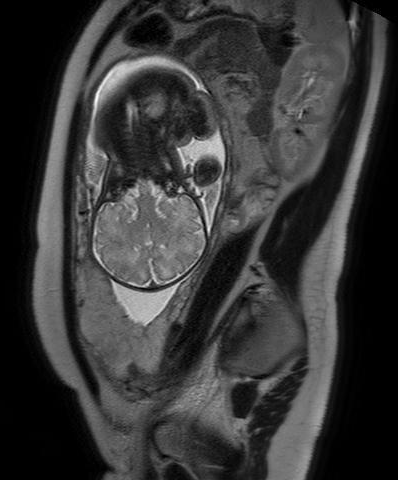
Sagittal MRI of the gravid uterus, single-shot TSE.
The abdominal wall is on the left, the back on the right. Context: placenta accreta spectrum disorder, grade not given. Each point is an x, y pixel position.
Fetal trunk: (144, 150).
Maternal kidney: (298, 161).
Paraspinal muscle: (298, 221).
Iliopsoas muscle: (217, 281).
Hip bone: (266, 313).
Placenta: (117, 338).
Femoral head: (180, 439).